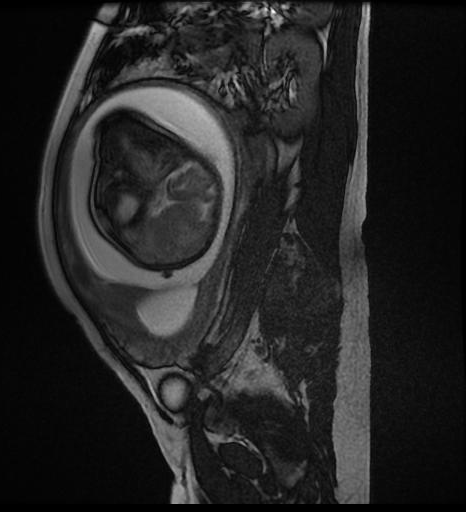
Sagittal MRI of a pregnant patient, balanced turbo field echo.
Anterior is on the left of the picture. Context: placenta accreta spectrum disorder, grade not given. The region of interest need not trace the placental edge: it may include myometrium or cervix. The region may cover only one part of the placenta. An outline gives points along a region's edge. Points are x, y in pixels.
The placenta accreta region of interest spans about 20% of the picture's height.
Placenta accreta region of interest: outline 231,255 229,278 219,312 203,342 191,355 187,369 178,363 148,366 132,359 111,340 85,306 79,290 89,291 96,282 105,279 150,290 132,303 132,313 151,337 167,340 181,335 198,309 203,281.